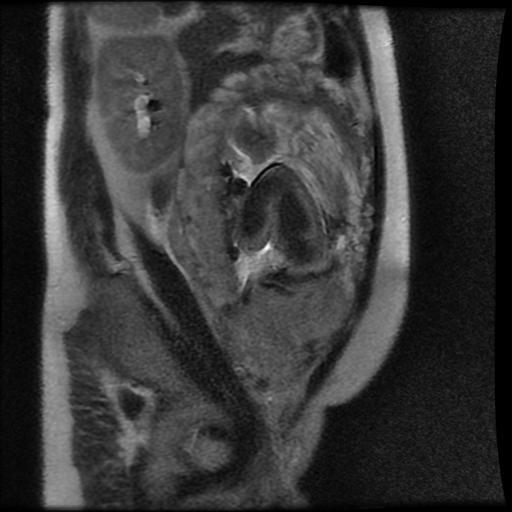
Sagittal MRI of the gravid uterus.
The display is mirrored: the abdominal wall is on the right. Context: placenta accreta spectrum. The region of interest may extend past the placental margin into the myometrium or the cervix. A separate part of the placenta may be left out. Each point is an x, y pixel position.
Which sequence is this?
Single-shot TSE.
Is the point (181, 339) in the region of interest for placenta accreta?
No, it lies outside the region.
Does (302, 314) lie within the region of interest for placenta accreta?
Yes.